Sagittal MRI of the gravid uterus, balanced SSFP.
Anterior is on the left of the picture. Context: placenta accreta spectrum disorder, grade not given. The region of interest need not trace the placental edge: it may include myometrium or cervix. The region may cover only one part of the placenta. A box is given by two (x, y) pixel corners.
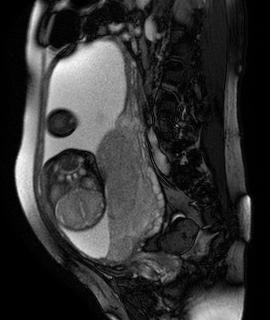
The region of interest for placenta accreta spans about 45% of the picture's height.
Position of the region of interest for placenta accreta: box (95, 115)-(162, 266).